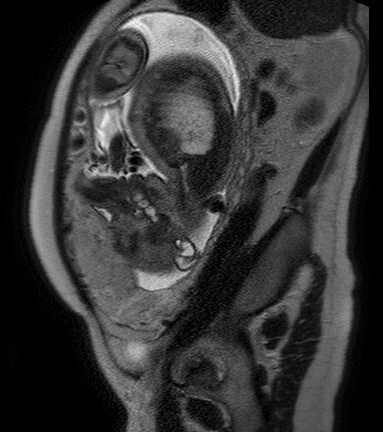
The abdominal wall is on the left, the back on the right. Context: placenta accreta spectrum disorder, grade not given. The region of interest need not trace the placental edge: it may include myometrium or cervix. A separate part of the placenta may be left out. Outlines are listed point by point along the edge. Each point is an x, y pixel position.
Sagittal MRI of the gravid uterus, single-shot TSE.
- The region of interest for placenta accreta is at most about 30% as thick as it is long.
Position of the region of interest for placenta accreta: outline 64,191 84,203 102,221 118,261 140,287 166,288 193,276 190,290 170,322 143,331 119,322 96,305 77,277 65,239.